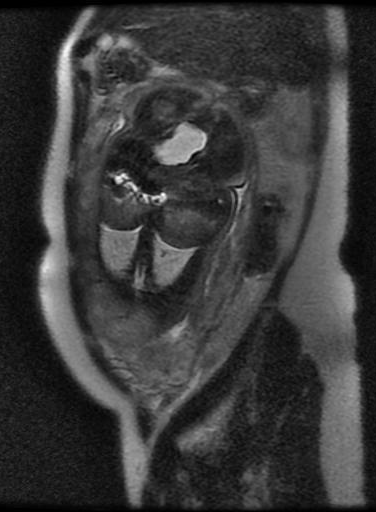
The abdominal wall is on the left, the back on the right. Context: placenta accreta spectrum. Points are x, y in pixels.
Placental MRI, sagittal, single-shot TSE.
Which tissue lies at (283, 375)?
Gluteal muscle.
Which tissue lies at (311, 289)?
Subcutaneous fat.
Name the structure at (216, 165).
Fetal trunk.